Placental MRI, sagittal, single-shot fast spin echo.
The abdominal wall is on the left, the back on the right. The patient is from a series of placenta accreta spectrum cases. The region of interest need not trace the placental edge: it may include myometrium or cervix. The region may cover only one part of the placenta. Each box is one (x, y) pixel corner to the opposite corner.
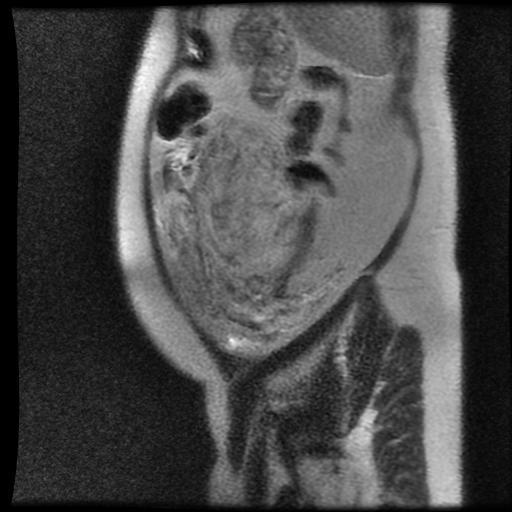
Position of the region of interest for placenta accreta: box (190, 130) to (310, 333).
- At its thickest the region measures about 55% of its long extent.
- It fills about 6% of the picture.